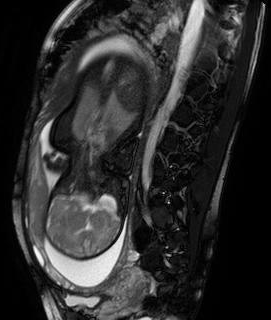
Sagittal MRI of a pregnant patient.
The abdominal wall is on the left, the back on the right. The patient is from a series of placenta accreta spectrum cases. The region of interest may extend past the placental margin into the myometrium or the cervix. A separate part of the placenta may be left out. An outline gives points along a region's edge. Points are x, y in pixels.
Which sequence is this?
Balanced SSFP.
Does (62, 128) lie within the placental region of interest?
No, it lies outside the region.
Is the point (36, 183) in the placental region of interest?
Yes, it lies within the region.
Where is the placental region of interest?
Placental region of interest: outline 39,141 41,168 45,180 43,248 31,240 27,221 26,203 26,189 30,166 36,145.